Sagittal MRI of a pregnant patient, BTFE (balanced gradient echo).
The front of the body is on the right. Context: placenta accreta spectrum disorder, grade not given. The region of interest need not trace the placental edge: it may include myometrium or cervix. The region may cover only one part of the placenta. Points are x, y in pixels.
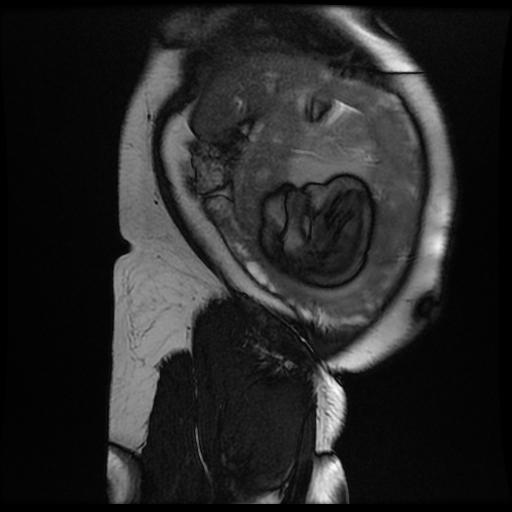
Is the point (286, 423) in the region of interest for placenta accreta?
No, it lies outside the region.
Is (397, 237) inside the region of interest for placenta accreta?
Yes, it is inside.
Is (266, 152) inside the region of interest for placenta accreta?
Yes.